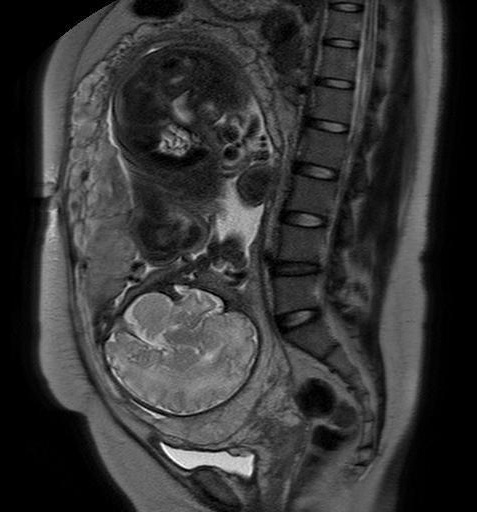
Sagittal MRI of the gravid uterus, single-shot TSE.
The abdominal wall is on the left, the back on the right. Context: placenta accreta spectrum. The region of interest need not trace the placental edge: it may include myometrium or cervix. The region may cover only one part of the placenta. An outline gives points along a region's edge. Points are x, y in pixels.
The region of interest for placenta accreta fills about 7% of the picture. It spans about 60% of the picture's height.
Region of interest for placenta accreta: outline 108,140 119,165 133,239 126,276 117,290 97,305 93,319 103,366 159,424 206,415 233,401 247,385 264,345 250,276 255,246 264,305 282,349 297,409 291,422 269,425 246,445 184,445 110,393 80,314 81,264 69,196 72,163 95,142.